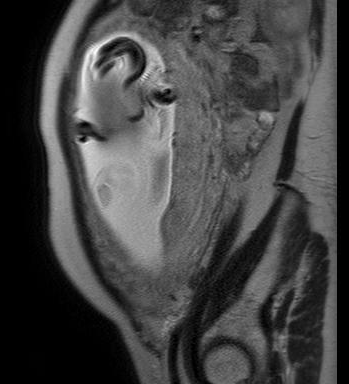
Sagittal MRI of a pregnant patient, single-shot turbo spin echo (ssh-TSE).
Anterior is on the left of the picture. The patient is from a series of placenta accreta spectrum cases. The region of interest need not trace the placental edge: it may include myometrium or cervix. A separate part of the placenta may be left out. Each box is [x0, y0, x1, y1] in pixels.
Position of the region of interest for placenta accreta: box [162, 37, 227, 283].
- From top to bottom the region covers roughly 65% of the picture.
- It takes up about 8% of the picture's area.